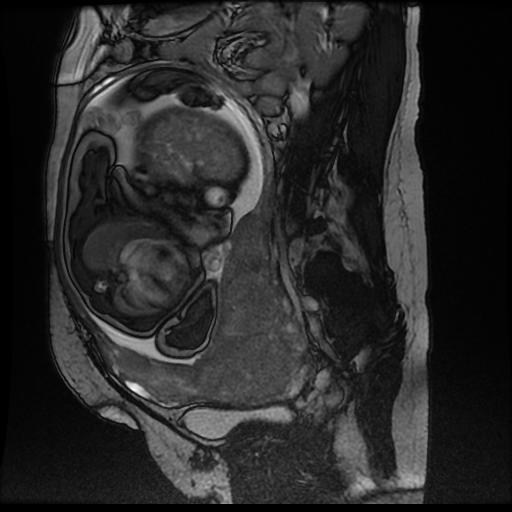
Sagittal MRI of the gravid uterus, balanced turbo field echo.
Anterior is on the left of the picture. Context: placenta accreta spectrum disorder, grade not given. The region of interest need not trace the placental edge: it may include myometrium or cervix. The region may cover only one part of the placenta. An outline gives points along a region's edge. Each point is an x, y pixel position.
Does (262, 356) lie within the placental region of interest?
Yes, it is inside.
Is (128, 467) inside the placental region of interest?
No.
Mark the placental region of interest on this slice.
Placental region of interest: outline 257,198 270,225 284,300 298,336 305,347 325,358 336,375 339,411 317,422 295,418 290,405 231,408 191,402 170,406 145,399 107,371 93,336 93,330 123,349 157,361 186,366 196,362 219,320 223,275 234,232.